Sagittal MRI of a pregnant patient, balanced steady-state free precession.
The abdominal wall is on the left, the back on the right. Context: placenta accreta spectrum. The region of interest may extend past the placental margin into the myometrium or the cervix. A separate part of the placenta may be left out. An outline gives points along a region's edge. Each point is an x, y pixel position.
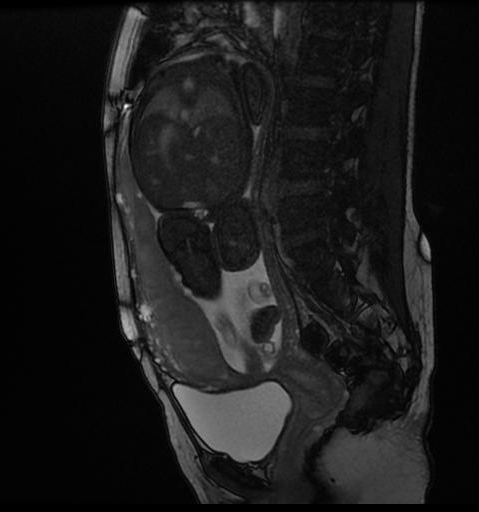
- The region of interest for placenta accreta spans about 60% of the picture's height.
Position of the region of interest for placenta accreta: outline 127,107 124,151 130,172 152,215 159,251 182,294 200,314 227,362 243,373 264,376 282,355 309,357 320,364 346,392 326,415 306,419 294,408 286,389 269,378 236,391 202,391 173,377 152,353 140,316 130,247 114,186 120,116.